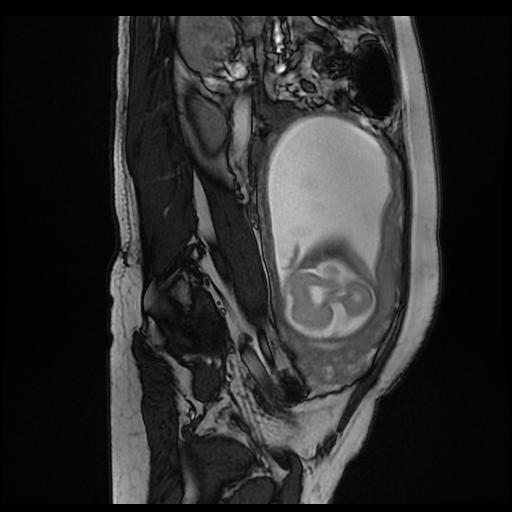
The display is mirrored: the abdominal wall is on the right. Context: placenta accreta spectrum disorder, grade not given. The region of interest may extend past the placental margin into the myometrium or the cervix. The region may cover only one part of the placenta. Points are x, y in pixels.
Placental MRI, sagittal.
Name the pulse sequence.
Balanced steady-state free precession.
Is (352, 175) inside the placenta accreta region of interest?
No, it lies outside the region.
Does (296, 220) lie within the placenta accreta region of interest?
No.